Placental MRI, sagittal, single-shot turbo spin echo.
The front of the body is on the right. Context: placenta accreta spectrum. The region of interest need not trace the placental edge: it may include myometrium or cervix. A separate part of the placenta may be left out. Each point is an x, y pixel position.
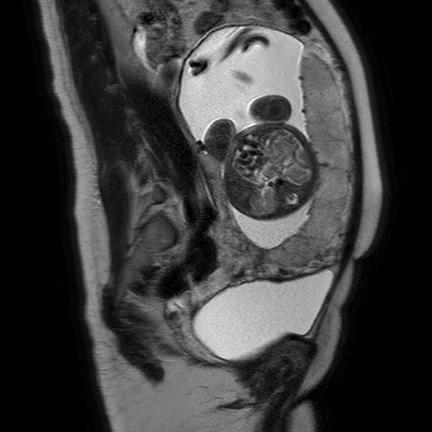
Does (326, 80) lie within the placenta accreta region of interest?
Yes.
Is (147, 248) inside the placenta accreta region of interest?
No, it is outside.
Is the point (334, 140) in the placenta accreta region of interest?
Yes.